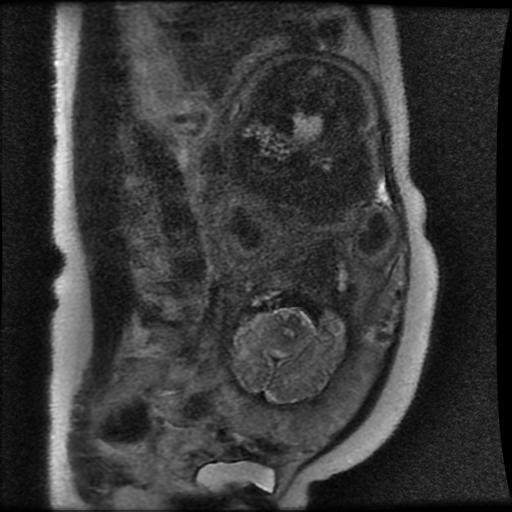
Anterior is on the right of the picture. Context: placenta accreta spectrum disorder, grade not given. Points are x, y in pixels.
Sagittal MRI of a pregnant patient, single-shot TSE.
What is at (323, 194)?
Fetal trunk.
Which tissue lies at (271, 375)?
Fetal brain.
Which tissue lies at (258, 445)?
Myometrium.
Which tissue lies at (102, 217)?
Paraspinal muscle.
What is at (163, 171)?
Iliopsoas muscle.